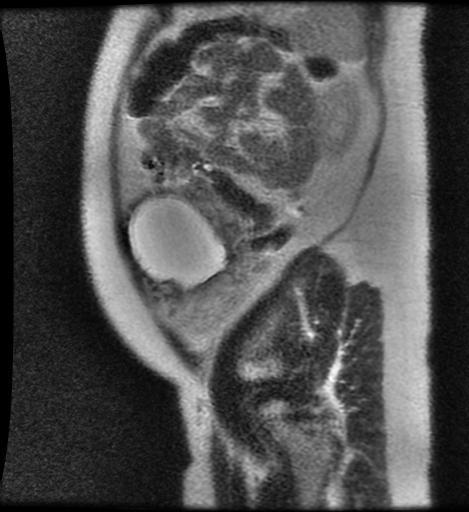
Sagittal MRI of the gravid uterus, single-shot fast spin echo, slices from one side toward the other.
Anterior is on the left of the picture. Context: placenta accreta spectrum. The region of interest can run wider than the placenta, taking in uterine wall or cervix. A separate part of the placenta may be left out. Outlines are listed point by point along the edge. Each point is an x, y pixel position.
Image 1: placenta accreta region of interest, outline 237,264 233,298 215,322 181,320 156,302 148,284 161,282 189,289 224,266.
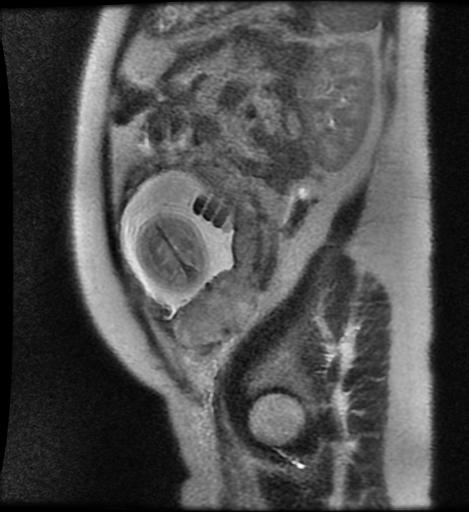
Image 2: region of interest, outline 228,270 245,270 253,287 247,317 223,341 196,346 177,344 164,328 150,300 172,321.
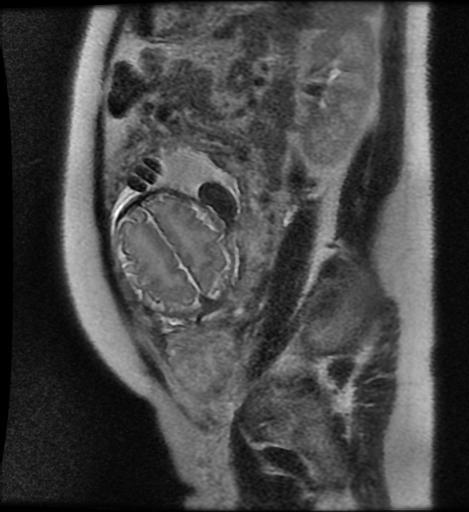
Image 3: region of interest, outline 212,151 251,162 274,192 280,218 260,303 238,355 229,396 207,404 189,395 144,325 176,335 195,323 214,321 233,296 241,272 237,227 243,198 232,175.
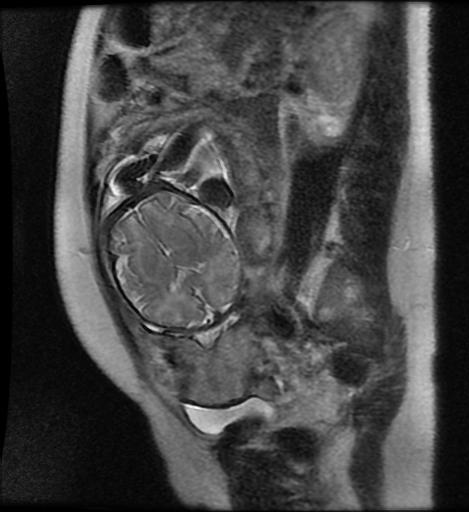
Image 4: region of interest, outline 229,135 254,155 268,203 270,294 260,323 255,386 241,401 217,407 195,404 176,393 125,311 143,328 196,339 212,348 238,321 250,257 239,234 243,209 224,150.
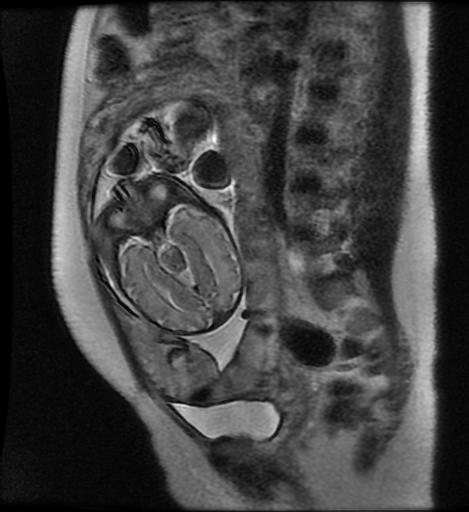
Image 5: region of interest, outline 217,116 247,119 255,133 283,286 276,358 280,388 269,399 233,399 211,405 170,400 162,394 140,368 111,303 118,302 134,316 206,351 219,368 225,370 239,350 246,325 237,218 239,183.
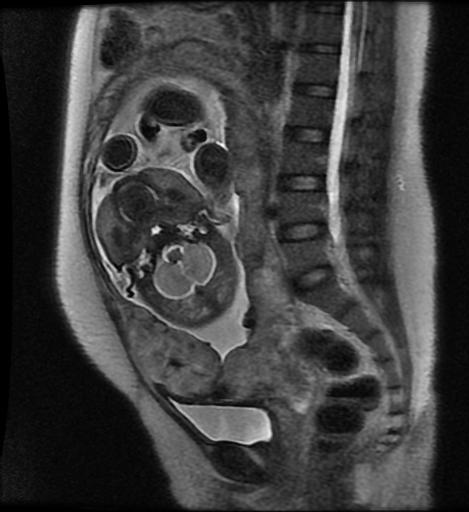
Image 6: region of interest, outline 219,90 239,92 263,135 274,243 294,330 309,366 306,404 295,408 271,399 179,398 157,386 130,341 117,304 140,305 172,331 206,341 222,361 254,336 256,310 237,246 242,202.
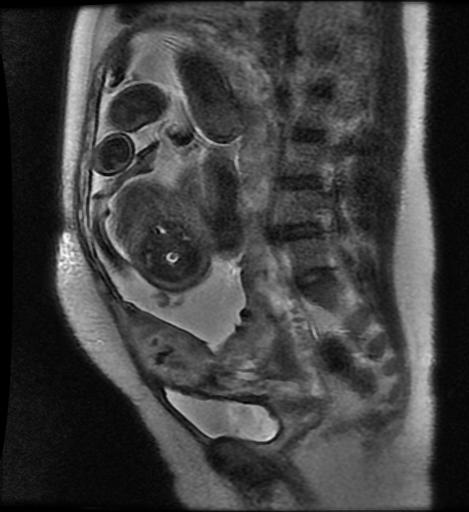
Image 7: region of interest, outline 226,48 249,53 279,99 271,238 284,285 316,355 316,394 206,395 165,384 141,361 123,305 178,328 214,354 243,318 249,297 240,125 230,72 219,50.
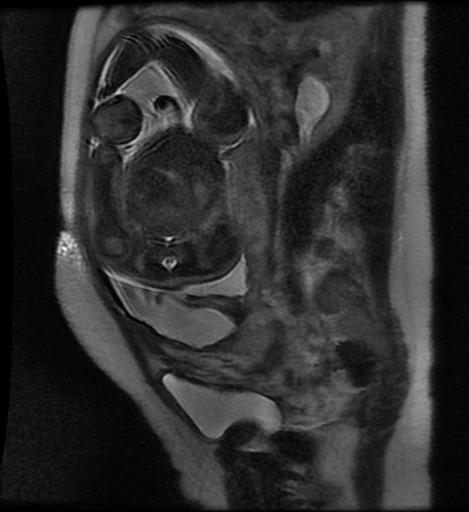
Image 8: region of interest, outline 247,142 266,149 274,164 277,260 290,307 319,340 313,366 285,392 200,379 170,364 138,323 198,347 236,335 255,276 229,157.
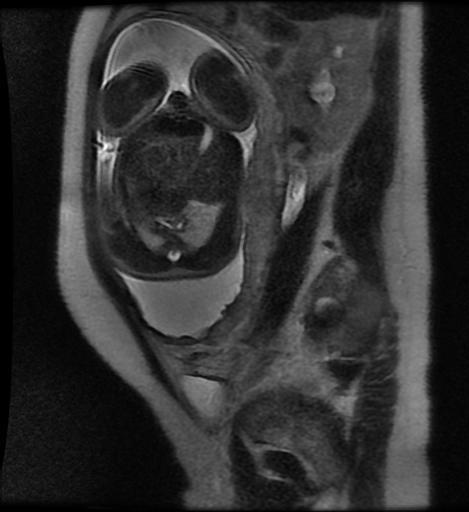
Image 9: region of interest, outline 255,76 280,100 287,198 254,326 238,357 209,366 177,353 157,333 176,339 205,335 245,289 246,215 259,140.
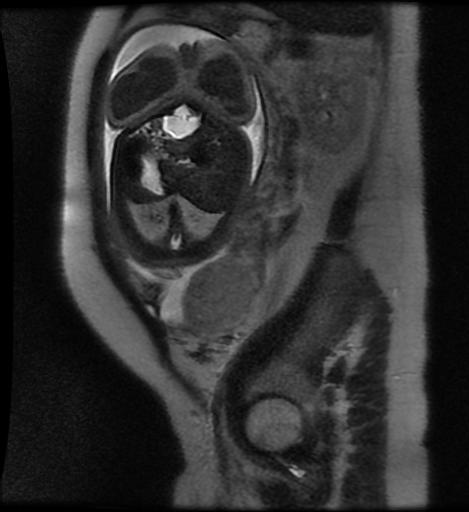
Image 10: region of interest, outline 261,77 281,116 267,293 246,328 194,328 188,309 194,282 232,247 266,154.